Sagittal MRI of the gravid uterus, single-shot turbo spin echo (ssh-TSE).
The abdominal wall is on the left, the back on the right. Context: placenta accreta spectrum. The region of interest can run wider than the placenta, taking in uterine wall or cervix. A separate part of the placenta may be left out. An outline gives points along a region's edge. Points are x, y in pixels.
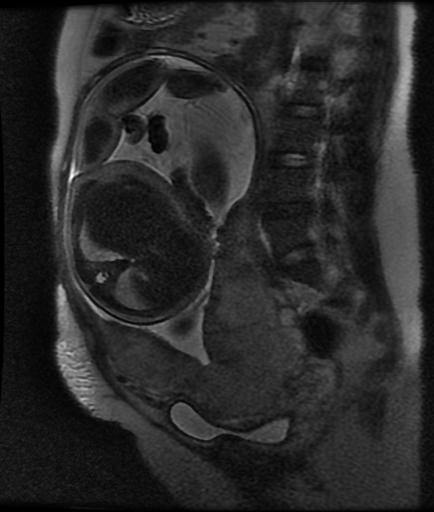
Position of the region of interest for placenta accreta: outline 250,195 264,260 313,364 331,368 334,399 314,416 295,410 259,423 224,423 191,398 158,405 139,399 115,376 93,323 137,330 200,367 211,363 205,320 222,252 220,230 232,206.
- At its thickest the region measures about 40% of its long extent.